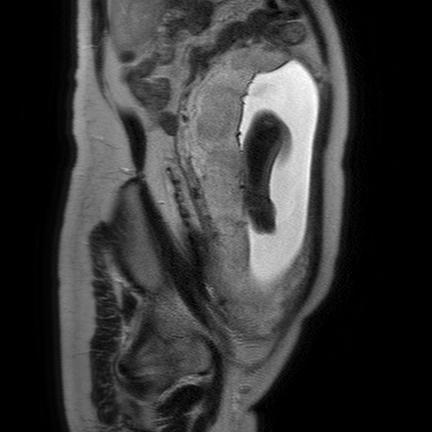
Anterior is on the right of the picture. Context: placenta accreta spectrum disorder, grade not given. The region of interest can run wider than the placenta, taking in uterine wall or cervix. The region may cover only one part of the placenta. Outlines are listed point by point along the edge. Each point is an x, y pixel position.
Sagittal MRI of a pregnant patient, single-shot turbo spin echo (ssh-TSE).
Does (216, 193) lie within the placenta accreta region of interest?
Yes, it lies within the region.
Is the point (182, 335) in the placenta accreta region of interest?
No, it is outside.
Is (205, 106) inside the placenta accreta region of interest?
Yes, it lies within the region.
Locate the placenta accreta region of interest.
Placenta accreta region of interest: outline 259,41 239,43 211,59 184,87 177,120 178,154 207,241 210,281 218,306 234,323 254,317 267,294 247,281 242,205 246,169 235,139 240,98 253,73 289,58.